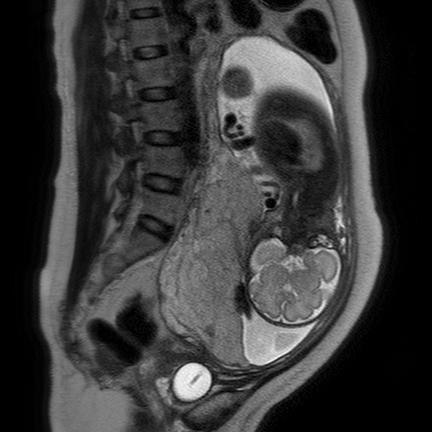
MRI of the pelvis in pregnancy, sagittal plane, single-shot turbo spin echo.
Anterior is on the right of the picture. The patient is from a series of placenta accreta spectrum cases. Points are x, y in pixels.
{"amniotic fluid": "(270, 64) and (266, 343)", "maternal vertebral body": "(162, 116) and (168, 161)", "placenta": "(217, 238)", "rectum or sigmoid colon": "(135, 331)"}